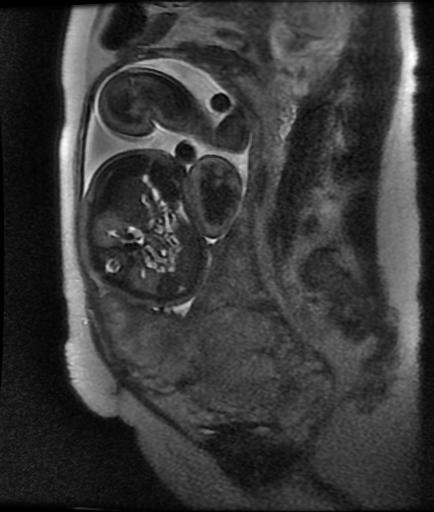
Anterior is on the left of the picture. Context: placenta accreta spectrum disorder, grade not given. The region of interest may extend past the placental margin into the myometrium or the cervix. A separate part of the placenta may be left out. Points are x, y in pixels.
Sagittal MRI of a pregnant patient, single-shot fast spin echo.
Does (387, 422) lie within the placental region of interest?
No, it is outside.
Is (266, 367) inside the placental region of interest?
Yes.
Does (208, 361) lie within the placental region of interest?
Yes.